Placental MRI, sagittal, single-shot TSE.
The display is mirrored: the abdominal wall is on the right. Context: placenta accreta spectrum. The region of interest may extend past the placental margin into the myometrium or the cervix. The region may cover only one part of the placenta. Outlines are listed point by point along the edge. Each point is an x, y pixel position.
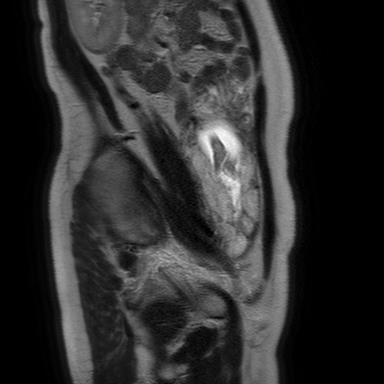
From top to bottom the placental region of interest covers roughly 30% of the picture. It fills about 3% of the picture.
Position of the placental region of interest: outline 243,138 240,170 244,208 236,220 232,197 202,150 187,146 184,151 202,191 207,222 221,249 232,259 240,257 249,245 259,221 258,172 251,146.